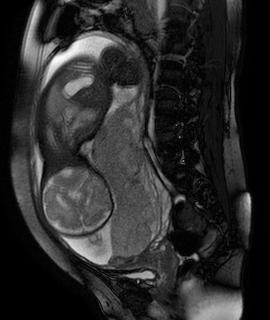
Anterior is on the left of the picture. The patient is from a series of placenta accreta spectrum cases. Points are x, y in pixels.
Sagittal MRI of the gravid uterus, balanced turbo field echo.
Position of the amniotic fluid: (92, 44) and (97, 254).
Position of the fetal brain: (89, 189) and (77, 220).
Position of the placenta: (136, 220).